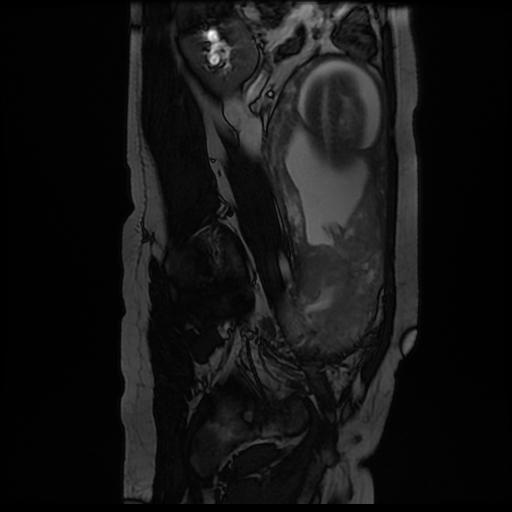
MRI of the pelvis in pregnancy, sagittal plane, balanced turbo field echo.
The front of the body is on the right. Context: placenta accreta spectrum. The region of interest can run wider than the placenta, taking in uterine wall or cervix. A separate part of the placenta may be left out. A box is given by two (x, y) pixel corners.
The placental region of interest takes up about 5% of the picture's area. From top to bottom the region covers roughly 40% of the picture.
Position of the placental region of interest: box (276, 163)-(382, 365).